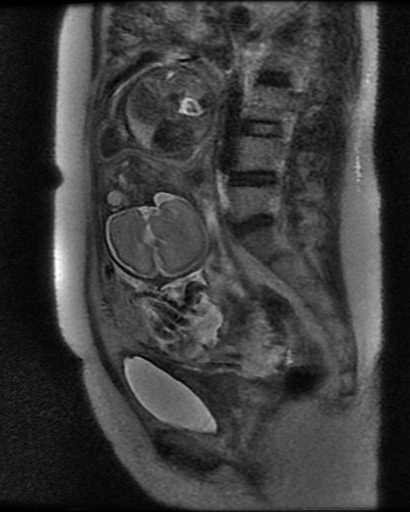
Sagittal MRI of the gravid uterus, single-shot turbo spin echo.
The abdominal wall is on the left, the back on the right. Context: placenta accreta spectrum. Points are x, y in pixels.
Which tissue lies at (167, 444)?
Pubic bone.
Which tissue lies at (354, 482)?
Subcutaneous fat.
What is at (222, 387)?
Cervix.
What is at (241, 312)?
Placenta.